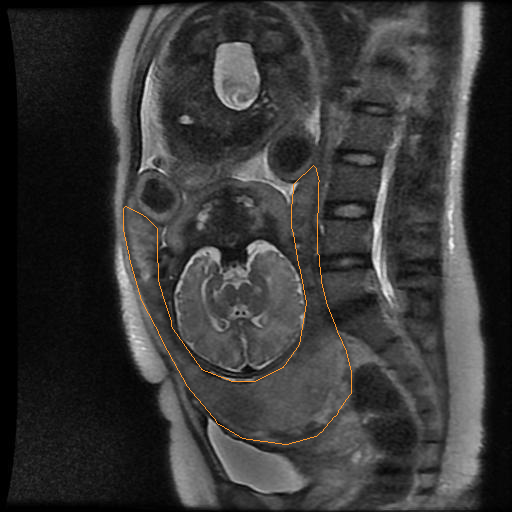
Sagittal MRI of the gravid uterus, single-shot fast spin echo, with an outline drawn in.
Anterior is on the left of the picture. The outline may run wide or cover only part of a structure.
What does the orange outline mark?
The placental region of interest. It takes up about 6% of the picture's area.